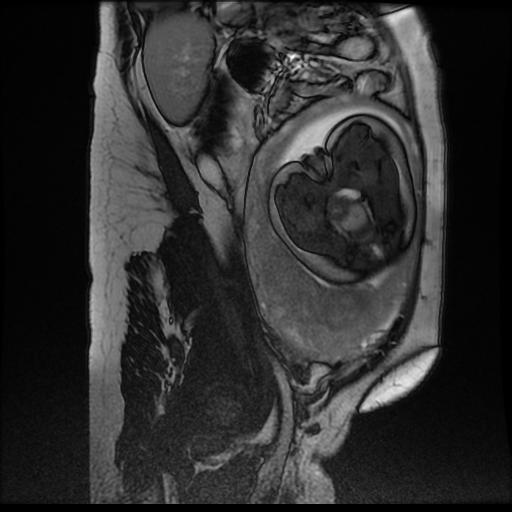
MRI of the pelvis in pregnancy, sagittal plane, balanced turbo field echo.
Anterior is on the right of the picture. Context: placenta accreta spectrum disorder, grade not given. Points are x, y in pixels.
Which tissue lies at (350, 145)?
Fetal limb.
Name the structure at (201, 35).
Maternal kidney.
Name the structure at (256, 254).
Placenta.
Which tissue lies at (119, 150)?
Subcutaneous fat.